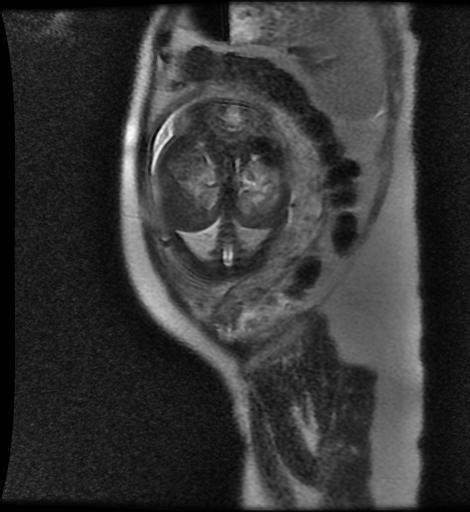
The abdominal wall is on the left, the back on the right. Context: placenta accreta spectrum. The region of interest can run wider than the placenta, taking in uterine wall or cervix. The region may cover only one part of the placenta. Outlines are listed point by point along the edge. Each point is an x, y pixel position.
Placental MRI, sagittal, single-shot turbo spin echo, slices from one side toward the other.
Image 1: placenta accreta region of interest, outline 283,108 312,144 320,171 322,212 311,245 283,281 266,315 242,330 222,331 202,323 188,309 163,253 176,269 209,286 245,278 271,263 293,222 298,198 297,164 279,117.
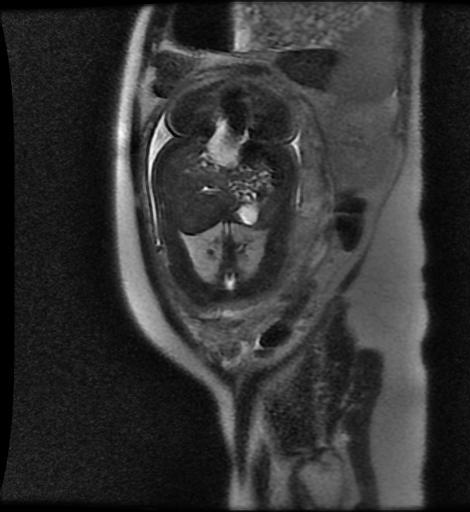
Image 2: region of interest, outline 311,102 333,177 333,218 327,250 309,286 290,305 281,320 268,325 247,359 232,368 211,357 193,340 185,324 227,319 258,309 276,298 295,254 300,222 302,142 306,110.
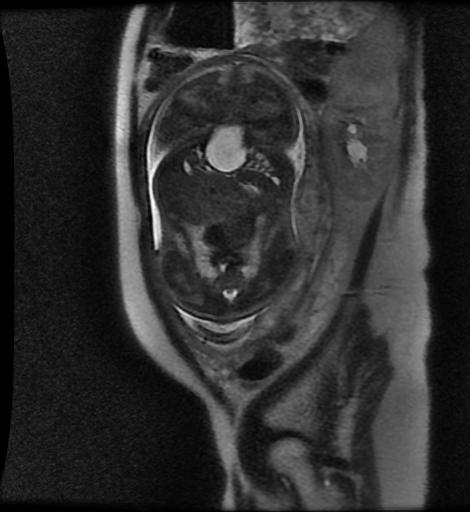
Image 3: region of interest, outline 300,95 309,106 310,101 320,125 321,160 329,191 329,229 294,314 263,340 245,347 259,320 285,290 303,257 297,203 307,155 308,129.
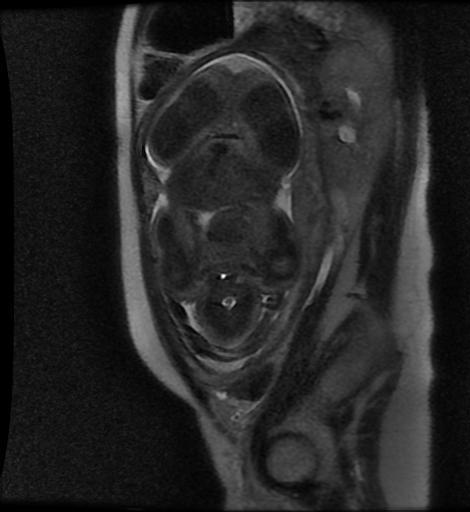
Image 4: region of interest, outline 312,118 324,193 327,236 317,272 292,322 281,337 265,350 284,301 302,271 303,237 296,221 294,187 303,166.
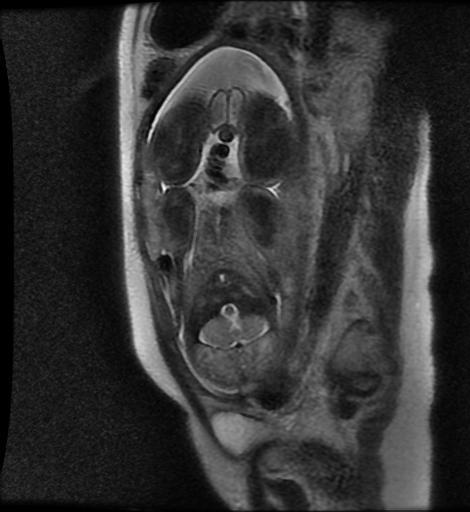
Image 5: region of interest, outline 301,128 309,231 296,323 287,357 281,366 283,296 278,255 286,222 283,192 296,168.
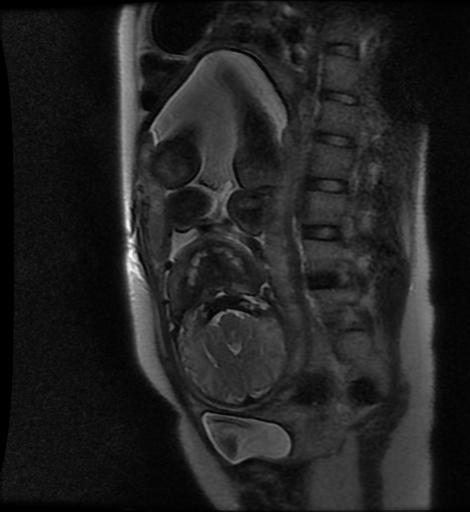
Image 6: region of interest, outline 291,126 300,150 292,178 289,237 298,261 298,286 308,326 308,356 298,380 283,389 291,374 293,337 288,313 267,277 267,242 282,176 286,148 283,134.
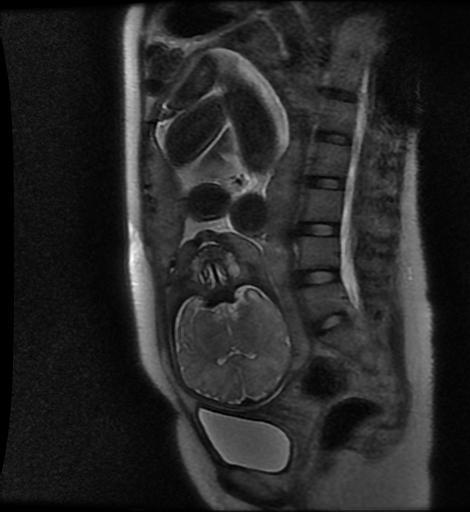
Image 7: region of interest, outline 301,133 302,166 288,232 288,251 292,279 307,326 309,342 309,353 294,384 299,392 318,401 317,420 310,433 272,420 259,412 285,389 291,379 295,362 291,326 265,259 264,238 270,224 269,179.
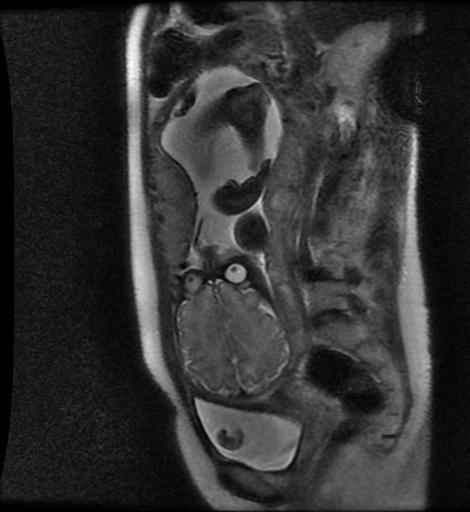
Image 8: region of interest, outline 288,120 294,134 303,141 304,151 304,174 293,244 297,290 307,326 303,372 311,384 339,406 341,419 335,423 274,413 260,405 281,393 287,377 296,367 297,345 271,284 267,264 273,230 264,203 267,179.
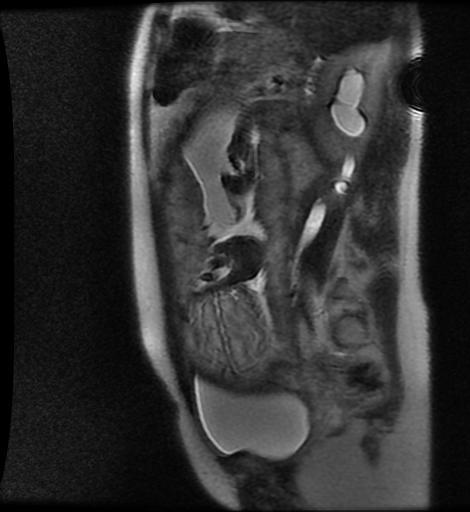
Image 9: region of interest, outline 266,134 277,138 287,187 285,289 288,324 296,349 294,363 283,361 281,341 266,298 266,252 270,235 259,208 262,145.